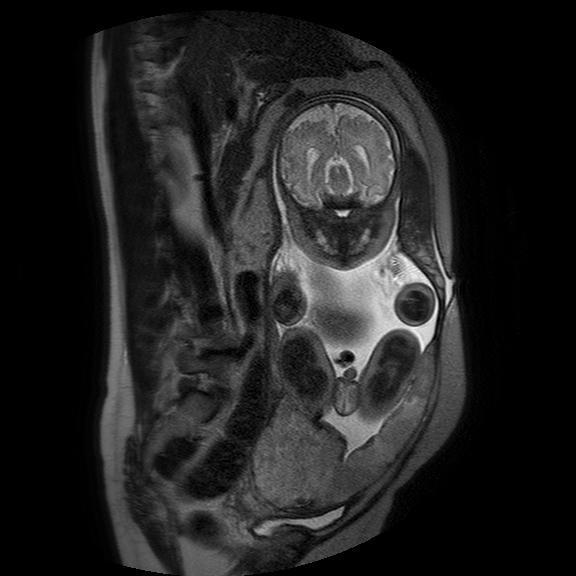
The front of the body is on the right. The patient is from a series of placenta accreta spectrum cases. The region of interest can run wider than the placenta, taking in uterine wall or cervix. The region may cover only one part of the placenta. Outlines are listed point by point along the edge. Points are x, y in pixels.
Sagittal MRI of a pregnant patient, single-shot turbo spin echo.
Position of the region of interest for placenta accreta: outline 434,337 399,410 371,443 349,459 341,456 343,444 336,433 271,398 241,483 227,499 233,509 253,517 318,512 380,475 402,451 430,402.
The region fills about 4% of the picture.